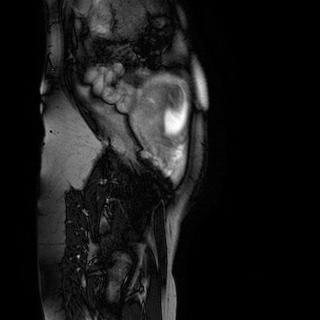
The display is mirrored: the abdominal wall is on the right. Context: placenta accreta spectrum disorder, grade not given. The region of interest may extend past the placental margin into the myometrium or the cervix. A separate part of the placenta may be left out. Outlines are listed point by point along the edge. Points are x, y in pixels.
MRI of the pelvis in pregnancy, sagittal plane, balanced SSFP.
{"placenta accreta region of interest": "outline 169,73 156,73 143,80 135,92 128,120 144,147 140,153 151,157 163,173 171,175 172,183 177,183 184,167 188,123 177,134 166,136 162,132 165,90 171,83 182,81"}
The region is at most about 30% as thick as it is long.